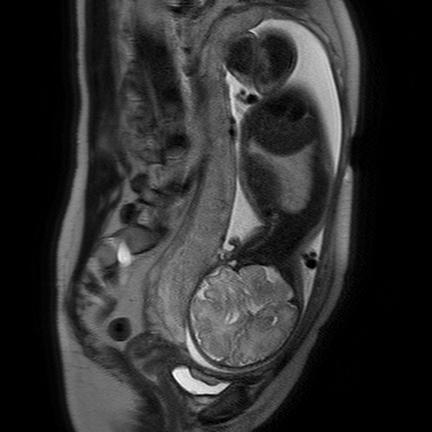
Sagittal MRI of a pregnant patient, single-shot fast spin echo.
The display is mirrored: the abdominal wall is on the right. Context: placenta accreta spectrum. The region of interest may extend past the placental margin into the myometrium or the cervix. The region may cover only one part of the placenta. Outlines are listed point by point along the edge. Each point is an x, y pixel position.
Region of interest for placenta accreta: outline (260, 5) (222, 17) (210, 29) (203, 50) (200, 84) (206, 156) (179, 232) (146, 283) (146, 331) (138, 336) (130, 350) (129, 359) (137, 371) (151, 378) (162, 365) (185, 360) (184, 304) (206, 259) (221, 241) (226, 225) (234, 165) (218, 54) (224, 36) (265, 19) (269, 12).
The region is at most about 10% as thick as it is long. It takes up about 7% of the picture's area.